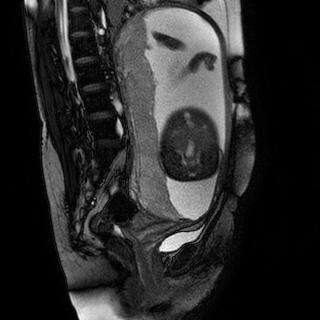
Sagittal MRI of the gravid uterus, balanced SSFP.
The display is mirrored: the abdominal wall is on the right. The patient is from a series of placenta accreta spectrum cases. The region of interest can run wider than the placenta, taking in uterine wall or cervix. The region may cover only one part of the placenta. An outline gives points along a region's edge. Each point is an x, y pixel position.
At its thickest the placental region of interest measures about 15% of its long extent. From top to bottom the region covers roughly 70% of the picture.
Placental region of interest: outline (140, 11) (121, 27) (115, 44) (115, 73) (131, 154) (130, 193) (137, 207) (136, 215) (122, 229) (132, 241) (152, 240) (188, 224) (169, 205) (158, 169) (157, 137) (151, 119) (153, 80) (143, 54) (145, 29).